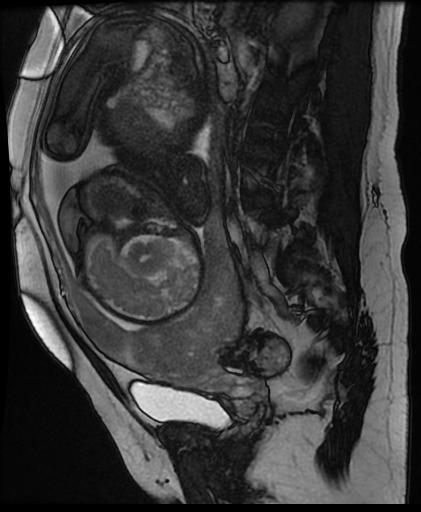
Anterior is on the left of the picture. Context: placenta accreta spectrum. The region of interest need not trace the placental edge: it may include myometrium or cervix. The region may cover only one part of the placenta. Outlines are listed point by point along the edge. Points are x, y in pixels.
Placental MRI, sagittal, balanced steady-state free precession.
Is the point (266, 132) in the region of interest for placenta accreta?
No, it lies outside the region.
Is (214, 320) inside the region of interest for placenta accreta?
Yes, it is inside.
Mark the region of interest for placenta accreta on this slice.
Region of interest for placenta accreta: outline 37,159 43,206 73,279 93,307 127,328 159,324 188,311 203,284 206,222 224,175 226,231 242,320 239,338 223,349 223,362 228,369 255,379 248,395 162,384 109,357 86,335 65,296 36,214 31,186.